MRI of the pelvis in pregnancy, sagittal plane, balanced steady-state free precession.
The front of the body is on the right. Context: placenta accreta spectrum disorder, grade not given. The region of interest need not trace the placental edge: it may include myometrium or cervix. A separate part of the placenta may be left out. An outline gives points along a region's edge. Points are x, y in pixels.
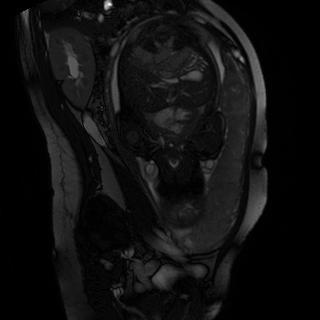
{"region of interest for placenta accreta": "outline (226, 48) (220, 48) (226, 70) (220, 107) (227, 120) (227, 140) (211, 179) (206, 212) (193, 232) (179, 239) (186, 254) (219, 248) (233, 231) (241, 203) (252, 108) (247, 75)"}
The region is at most about 15% as thick as it is long. It fills about 6% of the picture.